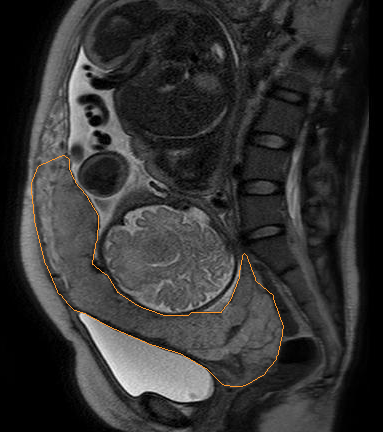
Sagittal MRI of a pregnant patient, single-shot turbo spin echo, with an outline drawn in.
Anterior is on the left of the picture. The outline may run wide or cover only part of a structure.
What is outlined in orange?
The placental region of interest. It spans about 55% of the picture's height.